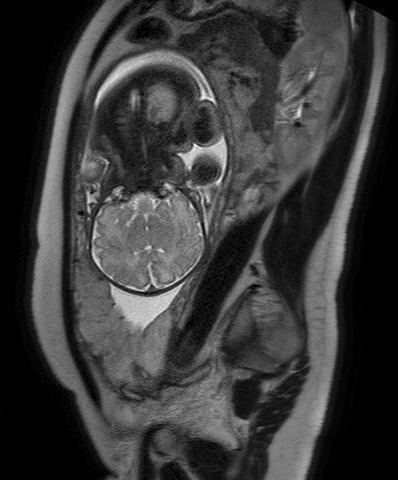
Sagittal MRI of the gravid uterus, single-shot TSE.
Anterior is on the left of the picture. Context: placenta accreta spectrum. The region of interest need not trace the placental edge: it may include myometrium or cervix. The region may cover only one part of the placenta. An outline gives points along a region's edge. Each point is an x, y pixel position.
The placenta accreta region of interest takes up about 4% of the picture's area. From top to bottom the region covers roughly 35% of the picture.
Placenta accreta region of interest: outline (75, 236) (86, 247) (92, 269) (107, 283) (118, 315) (134, 332) (143, 333) (155, 317) (178, 305) (167, 322) (166, 356) (154, 396) (115, 386) (98, 370) (84, 343) (71, 305).